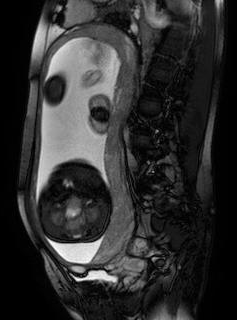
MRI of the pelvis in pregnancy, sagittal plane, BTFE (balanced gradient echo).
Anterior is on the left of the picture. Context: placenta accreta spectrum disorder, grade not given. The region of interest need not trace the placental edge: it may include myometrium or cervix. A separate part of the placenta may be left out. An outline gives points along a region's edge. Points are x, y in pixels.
Placenta accreta region of interest: outline 85,23 109,25 128,34 138,50 140,68 136,92 122,130 126,150 125,171 137,222 123,256 118,260 94,265 92,261 107,236 115,209 106,167 106,149 121,69 120,52 104,40 92,36 76,36 50,54 46,70 48,49 56,38 64,30.
The region is at most about 10% as thick as it is long.